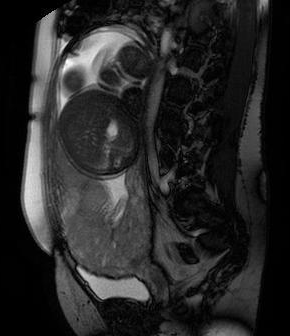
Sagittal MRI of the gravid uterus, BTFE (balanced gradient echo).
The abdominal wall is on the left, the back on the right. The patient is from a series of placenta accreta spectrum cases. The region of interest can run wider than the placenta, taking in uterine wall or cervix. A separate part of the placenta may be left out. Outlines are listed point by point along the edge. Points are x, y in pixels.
The placenta accreta region of interest spans about 45% of the picture's height.
Position of the placenta accreta region of interest: outline (49, 125) (75, 171) (104, 188) (105, 197) (95, 219) (115, 228) (126, 212) (136, 172) (144, 162) (150, 256) (142, 278) (138, 274) (121, 279) (95, 276) (72, 257) (48, 194).